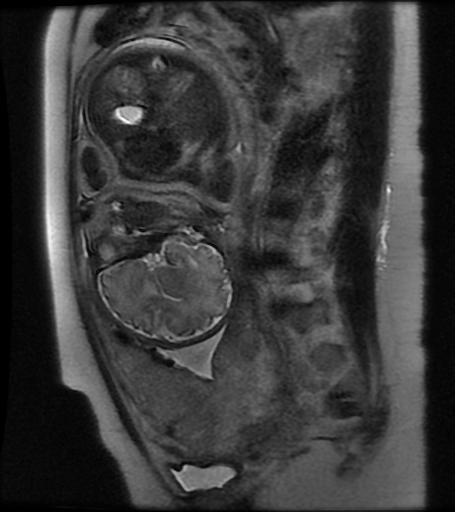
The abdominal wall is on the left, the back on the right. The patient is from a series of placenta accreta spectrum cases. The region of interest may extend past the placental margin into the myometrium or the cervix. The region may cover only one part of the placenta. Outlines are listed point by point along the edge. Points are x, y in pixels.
Sagittal MRI of a pregnant patient, single-shot turbo spin echo (ssh-TSE).
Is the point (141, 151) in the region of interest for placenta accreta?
No, it lies outside the region.
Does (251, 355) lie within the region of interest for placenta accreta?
Yes, it is inside.
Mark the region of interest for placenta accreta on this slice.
Region of interest for placenta accreta: outline (236, 204) (242, 209) (252, 287) (282, 342) (289, 391) (304, 436) (288, 452) (251, 459) (195, 459) (153, 442) (135, 422) (122, 384) (92, 325) (87, 292) (104, 321) (139, 353) (156, 357) (178, 373) (212, 382) (213, 360) (238, 308) (238, 276) (229, 246) (229, 212).